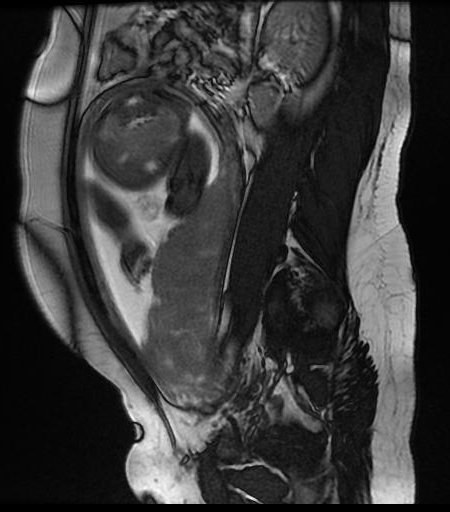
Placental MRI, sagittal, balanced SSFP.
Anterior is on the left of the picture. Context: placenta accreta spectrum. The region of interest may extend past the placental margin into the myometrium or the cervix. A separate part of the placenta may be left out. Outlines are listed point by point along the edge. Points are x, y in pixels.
Position of the region of interest for placenta accreta: outline (224, 154) (239, 165) (243, 190) (213, 333) (225, 385) (216, 408) (201, 412) (173, 405) (161, 394) (143, 364) (143, 348) (150, 336) (157, 259) (174, 231) (191, 219) (206, 190) (220, 180).
- The region fills about 6% of the picture.
- From top to bottom the region covers roughly 50% of the picture.